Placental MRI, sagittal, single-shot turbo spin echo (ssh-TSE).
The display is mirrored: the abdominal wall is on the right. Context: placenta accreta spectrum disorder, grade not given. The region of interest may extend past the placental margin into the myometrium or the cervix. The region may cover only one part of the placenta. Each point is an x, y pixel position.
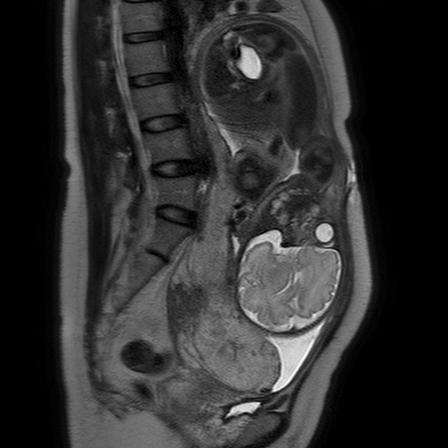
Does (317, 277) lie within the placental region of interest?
No, it lies outside the region.
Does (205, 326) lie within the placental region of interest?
Yes.